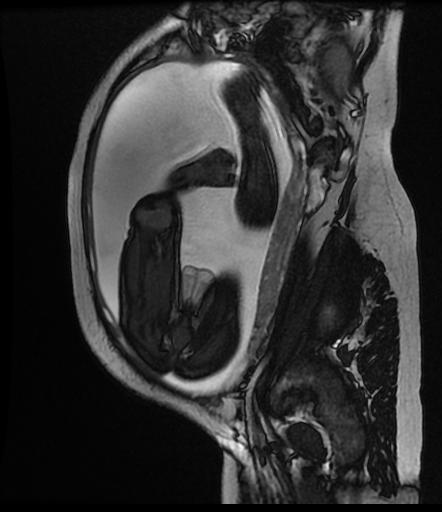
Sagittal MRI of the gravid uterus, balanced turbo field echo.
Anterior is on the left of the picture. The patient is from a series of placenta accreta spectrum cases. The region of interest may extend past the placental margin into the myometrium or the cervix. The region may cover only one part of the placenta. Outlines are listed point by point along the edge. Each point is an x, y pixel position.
- At its thickest the placental region of interest measures about 10% of its long extent.
Position of the placental region of interest: outline 286,122 293,124 304,139 307,178 304,210 271,323 250,362 248,344 253,334 261,280 281,203 293,169 294,154.